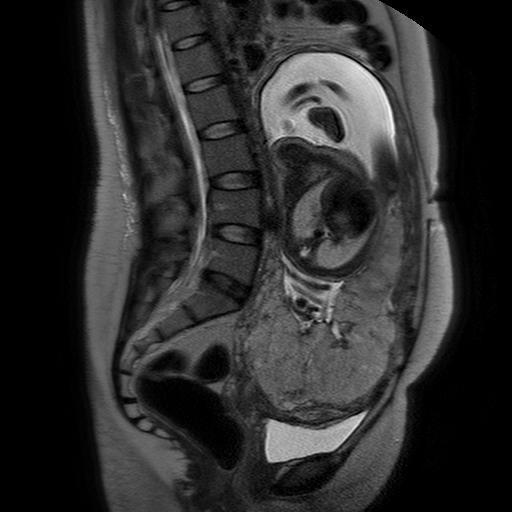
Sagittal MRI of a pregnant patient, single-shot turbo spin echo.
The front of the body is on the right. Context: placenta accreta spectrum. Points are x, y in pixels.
Position of the maternal bowel: (292, 36).
Position of the subcutaneous fat: (120, 238).
Position of the rectum or sigmoid colon: (213, 366) and (213, 440).
Position of the cervix: (248, 398).
Position of the maternal bladder: (282, 444).
Position of the pubic bone: (323, 468).